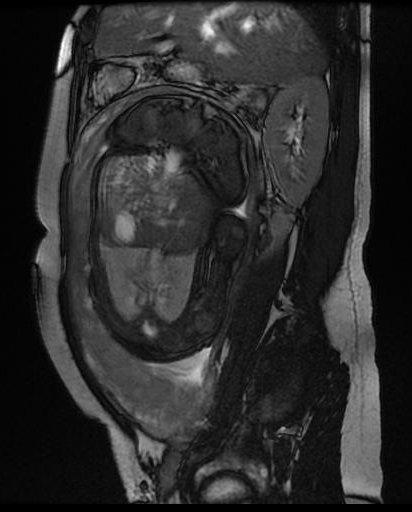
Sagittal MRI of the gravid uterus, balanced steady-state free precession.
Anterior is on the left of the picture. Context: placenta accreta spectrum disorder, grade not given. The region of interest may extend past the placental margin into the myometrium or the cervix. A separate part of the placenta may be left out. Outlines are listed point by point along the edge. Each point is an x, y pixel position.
The placenta accreta region of interest takes up about 5% of the picture's area. It is at most about 20% as thick as it is long.
Placenta accreta region of interest: outline (93, 152) (86, 162) (86, 291) (92, 310) (107, 334) (140, 363) (163, 378) (210, 389) (193, 421) (167, 437) (146, 433) (97, 381) (69, 317) (69, 182) (73, 160).